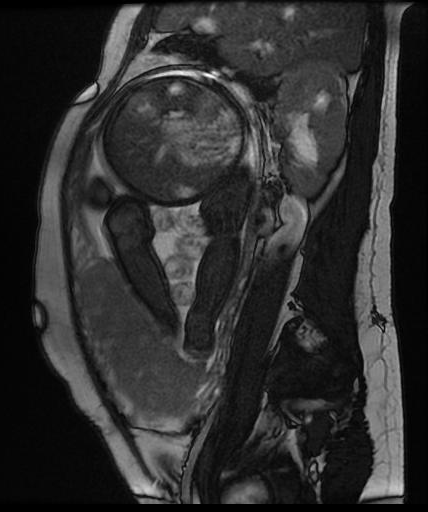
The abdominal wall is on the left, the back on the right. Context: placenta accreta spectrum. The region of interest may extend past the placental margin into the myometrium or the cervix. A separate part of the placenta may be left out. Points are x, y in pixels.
MRI of the pelvis in pregnancy, sagittal plane.
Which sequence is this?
Balanced steady-state free precession.
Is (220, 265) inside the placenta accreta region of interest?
No.
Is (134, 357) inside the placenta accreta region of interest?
Yes, it lies within the region.